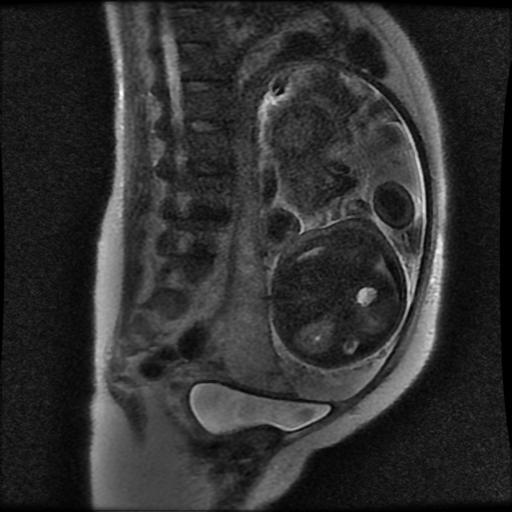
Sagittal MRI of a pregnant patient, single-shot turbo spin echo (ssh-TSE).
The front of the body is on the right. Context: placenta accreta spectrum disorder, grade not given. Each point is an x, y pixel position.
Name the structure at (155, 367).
Rectum or sigmoid colon.
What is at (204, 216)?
Maternal vertebral body.
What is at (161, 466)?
Subcutaneous fat.
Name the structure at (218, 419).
Maternal bladder.